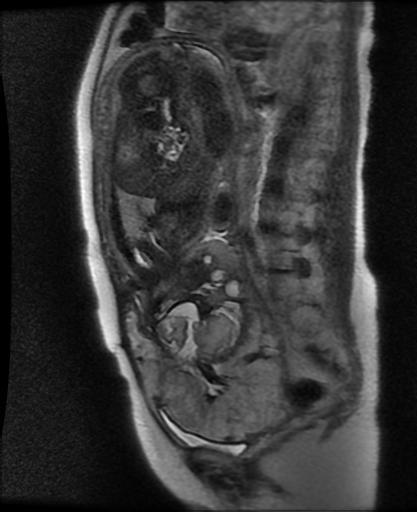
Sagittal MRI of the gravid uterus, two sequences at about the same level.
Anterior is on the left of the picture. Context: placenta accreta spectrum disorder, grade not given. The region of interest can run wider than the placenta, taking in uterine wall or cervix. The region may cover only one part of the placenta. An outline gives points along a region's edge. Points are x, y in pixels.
Image 1, single-shot turbo spin echo (ssh-TSE): placenta accreta region of interest, outline 123,294 137,310 138,322 172,362 202,381 215,396 223,392 226,382 221,369 243,351 252,302 259,298 275,318 284,350 285,420 281,428 256,442 226,445 184,432 157,404 132,359.
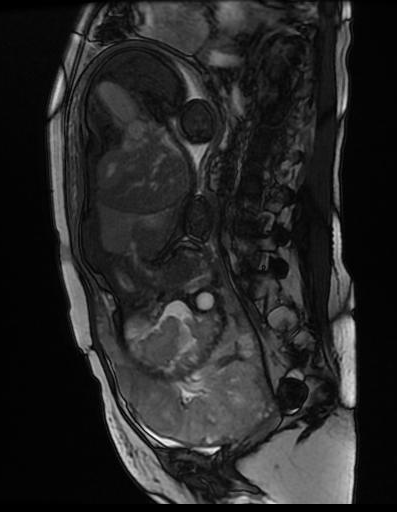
Image 2, balanced steady-state free precession: region of interest, outline 229,283 255,328 280,418 254,442 186,448 144,424 119,391 101,341 96,306 99,297 119,347 133,365 159,383 177,388 180,402 186,406 202,392 201,371 223,341 230,313.